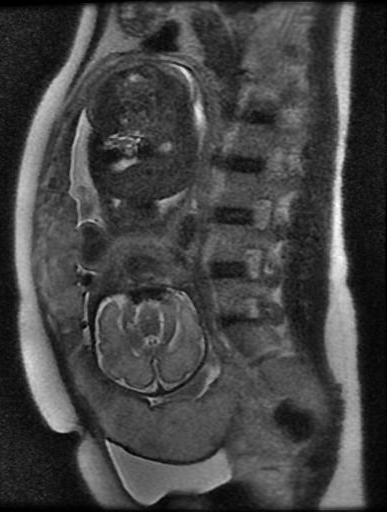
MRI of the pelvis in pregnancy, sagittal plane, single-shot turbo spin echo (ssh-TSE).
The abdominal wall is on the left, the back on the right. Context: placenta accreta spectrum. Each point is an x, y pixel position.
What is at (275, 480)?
Rectum or sigmoid colon.
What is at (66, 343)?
Placenta.
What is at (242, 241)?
Maternal vertebral body.
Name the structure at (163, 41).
Maternal bowel.
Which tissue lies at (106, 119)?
Fetal trunk.